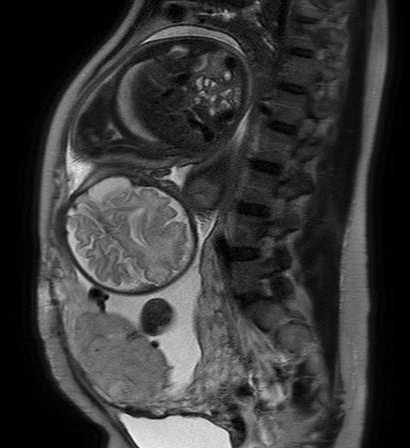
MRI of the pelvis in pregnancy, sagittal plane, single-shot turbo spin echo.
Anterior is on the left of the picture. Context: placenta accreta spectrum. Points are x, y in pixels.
{"fetal brain": "(162, 248)", "maternal vertebral body": "(244, 267)", "amniotic fluid": "(182, 296)", "placenta": "(115, 388)"}